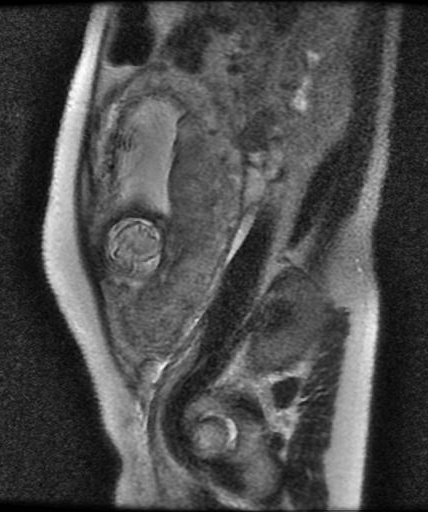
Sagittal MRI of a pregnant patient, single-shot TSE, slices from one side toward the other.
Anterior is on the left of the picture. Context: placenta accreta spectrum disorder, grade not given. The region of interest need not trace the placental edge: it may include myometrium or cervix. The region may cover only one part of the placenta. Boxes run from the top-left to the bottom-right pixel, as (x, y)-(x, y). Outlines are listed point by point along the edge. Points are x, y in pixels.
Image 1: region of interest for placenta accreta, outline (208, 99) (231, 132) (240, 167) (236, 227) (169, 355) (139, 367) (124, 361) (105, 325) (99, 280) (139, 291) (174, 257) (179, 219) (171, 186) (181, 128) (190, 108).
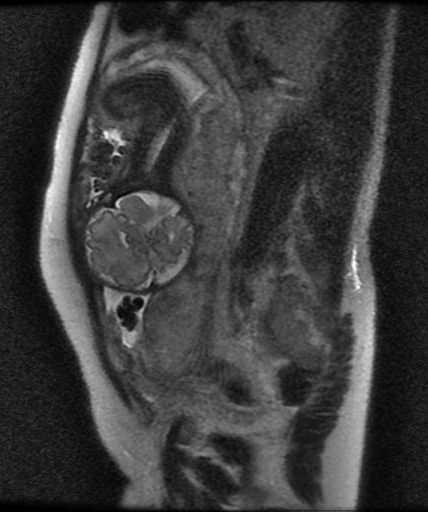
Image 2: region of interest, outline (211, 88) (244, 110) (231, 233) (205, 287) (211, 351) (198, 380) (150, 399) (129, 387) (110, 362) (107, 318) (116, 342) (133, 350) (152, 296) (197, 273) (195, 212) (175, 186) (181, 154).
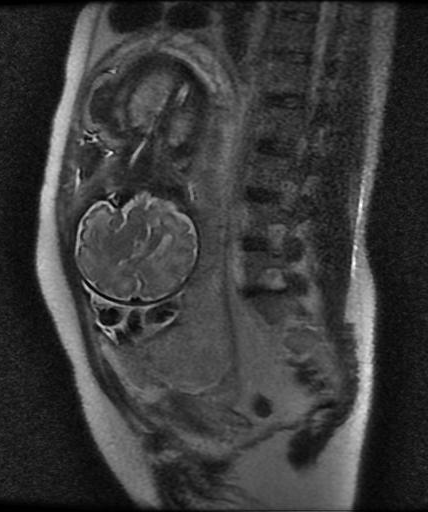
Image 3: region of interest, outline (219, 171) (228, 175) (223, 310) (232, 364) (226, 395) (215, 400) (230, 410) (236, 428) (196, 438) (128, 401) (107, 365) (97, 325) (128, 353) (170, 325) (199, 263) (197, 190).
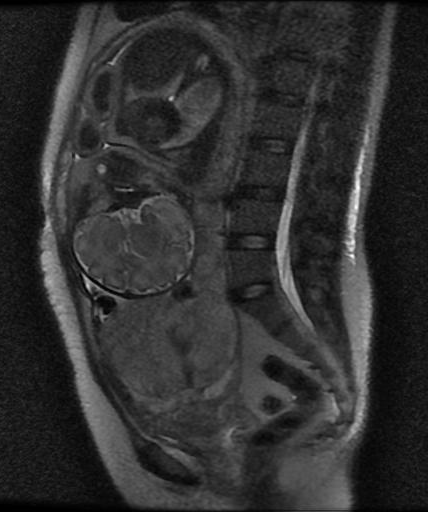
Image 4: region of interest, outline (234, 105) (236, 148) (223, 231) (237, 349) (234, 405) (251, 421) (218, 446) (186, 445) (158, 435) (133, 413) (104, 374) (92, 336) (98, 314) (103, 321) (162, 296) (189, 306) (198, 198).
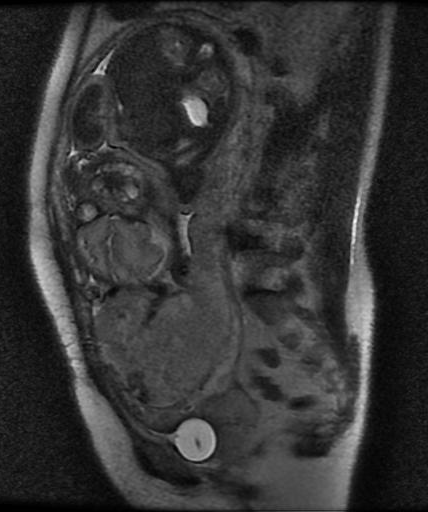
Image 5: region of interest, outline (212, 173) (238, 298) (232, 374) (250, 397) (250, 429) (229, 442) (201, 415) (162, 433) (140, 423) (114, 394) (92, 329) (109, 294) (125, 286) (151, 287) (162, 299) (188, 289) (194, 279) (194, 213).
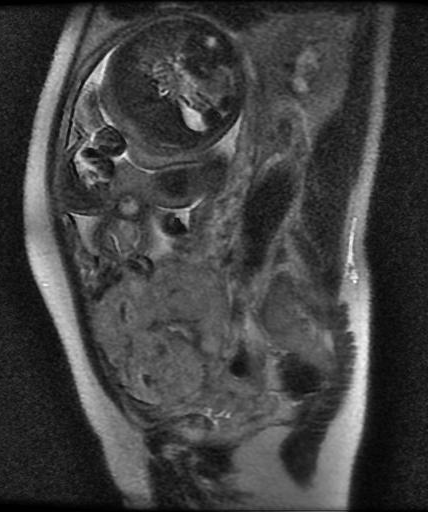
Image 6: region of interest, box (87, 251)-(267, 416).
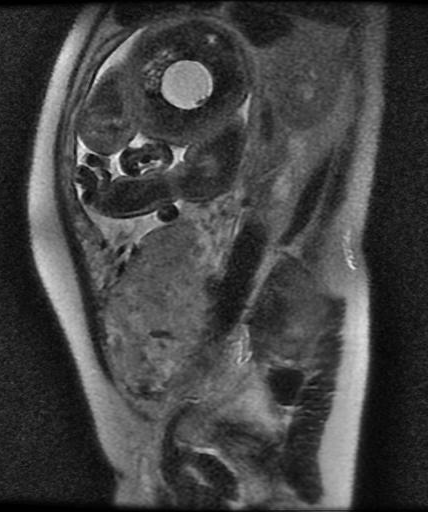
Image 7: region of interest, box (98, 224)-(224, 392).